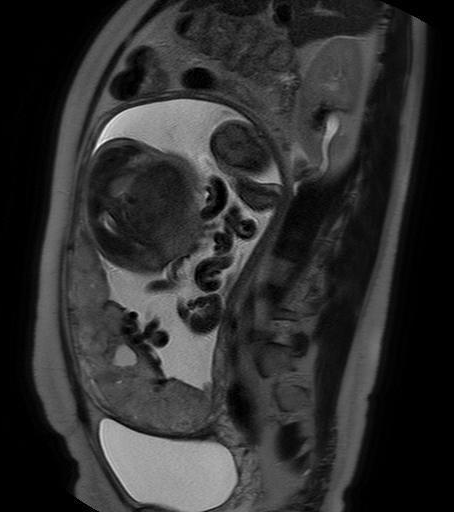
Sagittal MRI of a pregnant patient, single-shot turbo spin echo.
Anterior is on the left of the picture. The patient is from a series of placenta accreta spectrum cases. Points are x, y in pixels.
Amniotic fluid: (188, 138) and (194, 354).
Paraspinal muscle: (349, 269) and (337, 322).
Placenta: (124, 358).
Rectum or sigmoid colon: (241, 407).
Maternal bladder: (146, 466) and (207, 470).